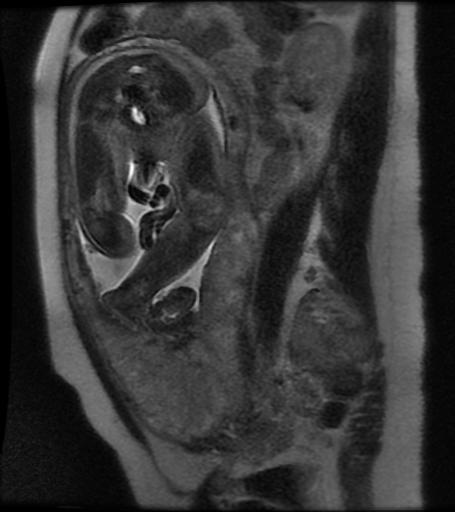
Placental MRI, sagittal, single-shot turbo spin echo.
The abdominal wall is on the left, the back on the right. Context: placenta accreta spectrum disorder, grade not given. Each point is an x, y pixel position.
Position of the maternal bowel: (204, 43).
Position of the fetal trunk: (174, 91).
Position of the paraspinal muscle: (362, 119).
Position of the subcutaneous fat: (389, 250) and (393, 475).
Position of the fetal limb: (168, 255).
Position of the placenta: (160, 388).